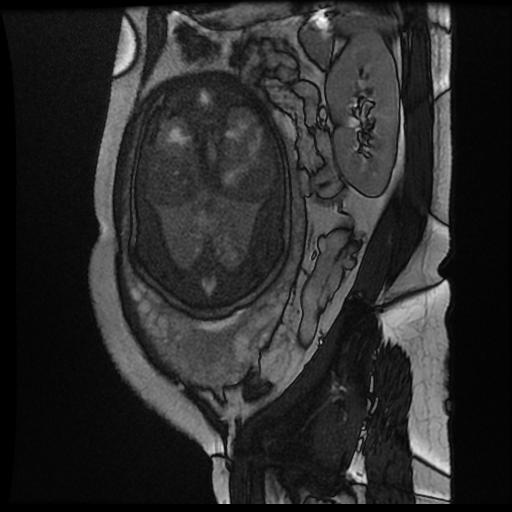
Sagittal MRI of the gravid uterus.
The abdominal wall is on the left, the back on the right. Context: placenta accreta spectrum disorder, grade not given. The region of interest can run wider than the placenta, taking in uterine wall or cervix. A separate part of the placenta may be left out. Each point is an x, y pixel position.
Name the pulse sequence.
Balanced SSFP.
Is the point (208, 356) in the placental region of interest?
Yes.
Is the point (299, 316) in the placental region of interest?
No, it is outside.
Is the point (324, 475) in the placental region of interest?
No, it lies outside the region.